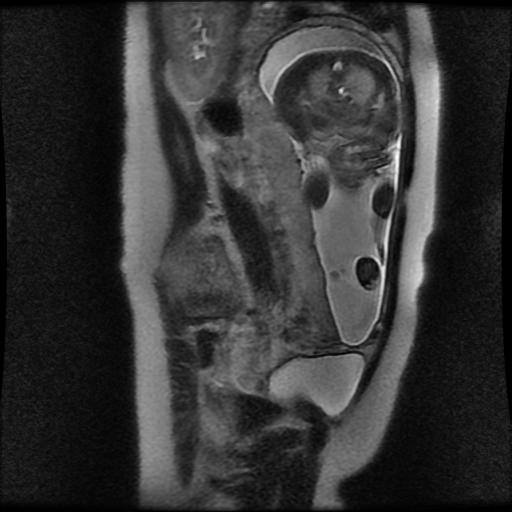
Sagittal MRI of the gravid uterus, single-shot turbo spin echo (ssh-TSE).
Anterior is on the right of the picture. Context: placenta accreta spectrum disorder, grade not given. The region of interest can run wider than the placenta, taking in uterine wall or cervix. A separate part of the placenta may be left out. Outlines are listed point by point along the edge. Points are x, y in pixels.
- The placenta accreta region of interest is at most about 20% as thick as it is long.
- It takes up about 4% of the picture's area.
Position of the placenta accreta region of interest: outline 254,82 243,94 244,165 275,261 277,318 288,339 333,346 339,342 292,150.